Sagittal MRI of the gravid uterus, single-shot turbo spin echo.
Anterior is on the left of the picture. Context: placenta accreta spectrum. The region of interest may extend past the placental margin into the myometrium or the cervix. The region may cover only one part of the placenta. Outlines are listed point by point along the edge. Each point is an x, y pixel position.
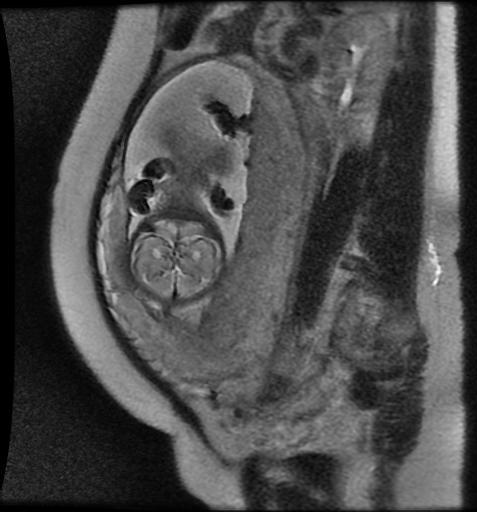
Position of the placenta accreta region of interest: outline (273, 79) (301, 139) (300, 220) (270, 371) (255, 393) (222, 400) (155, 370) (120, 327) (105, 297) (95, 236) (117, 159) (136, 290) (158, 317) (196, 324) (236, 254) (252, 105) (259, 85).
Measurements: The region fills about 11% of the picture. It spans about 65% of the picture's height.